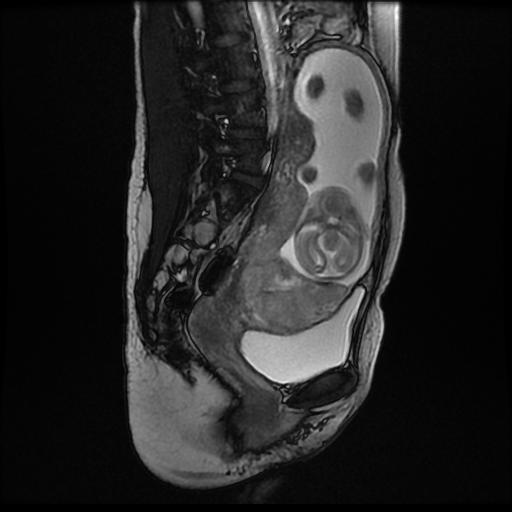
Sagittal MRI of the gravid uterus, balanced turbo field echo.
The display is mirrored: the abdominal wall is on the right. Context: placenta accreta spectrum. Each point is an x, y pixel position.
{"maternal vertebral body": "(246, 67)", "amniotic fluid": "(350, 144)", "fetal brain": "(347, 233)", "placenta": "(293, 308)", "cervix": "(209, 322)", "maternal bladder": "(327, 348)", "subcutaneous fat": "(149, 381)"}